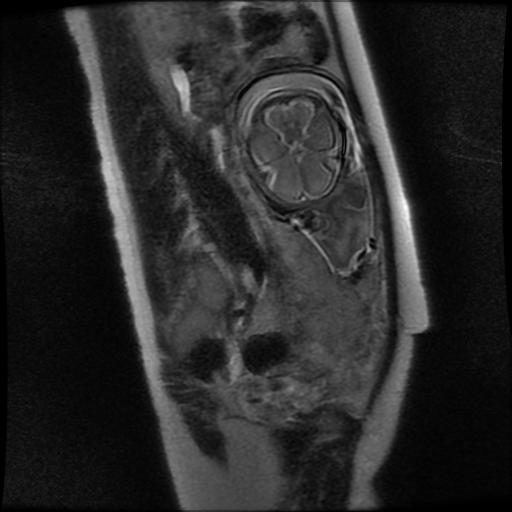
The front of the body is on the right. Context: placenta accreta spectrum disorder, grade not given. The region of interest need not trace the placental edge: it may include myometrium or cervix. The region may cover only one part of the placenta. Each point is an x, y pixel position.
Sagittal MRI of a pregnant patient, single-shot turbo spin echo (ssh-TSE).
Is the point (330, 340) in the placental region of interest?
Yes, it is inside.
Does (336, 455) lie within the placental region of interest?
No, it lies outside the region.